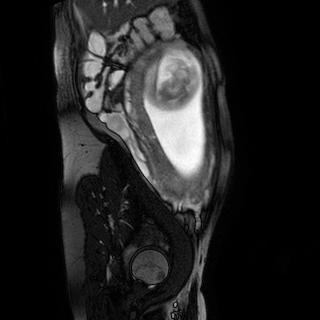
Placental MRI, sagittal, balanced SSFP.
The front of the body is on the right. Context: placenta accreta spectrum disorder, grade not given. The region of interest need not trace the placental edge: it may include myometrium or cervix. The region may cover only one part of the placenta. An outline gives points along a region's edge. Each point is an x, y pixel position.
The placental region of interest fills about 4% of the picture.
Placental region of interest: outline 154,44 127,69 124,96 129,121 150,165 154,184 162,197 178,209 199,206 208,194 210,169 190,180 177,179 141,107 144,69 150,57 159,49.